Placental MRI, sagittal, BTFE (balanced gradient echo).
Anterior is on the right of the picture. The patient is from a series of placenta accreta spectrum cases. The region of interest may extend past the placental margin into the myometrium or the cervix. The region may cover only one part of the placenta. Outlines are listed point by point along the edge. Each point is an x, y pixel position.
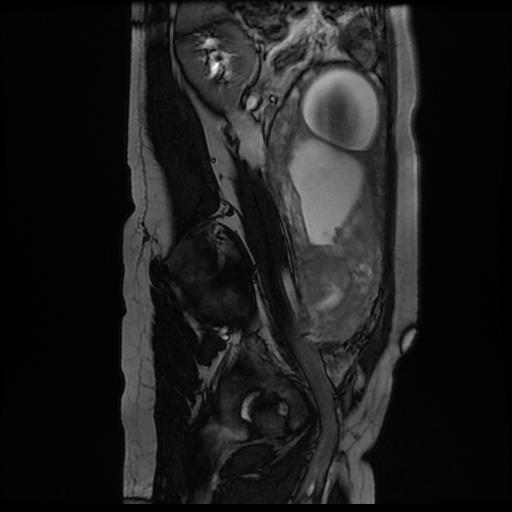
From top to bottom the region of interest for placenta accreta covers roughly 35% of the picture. It fills about 4% of the picture.
Region of interest for placenta accreta: outline 287,171 282,220 296,266 296,295 304,328 339,346 360,336 373,312 379,256 376,178 366,178 338,238 324,245 307,239 297,189.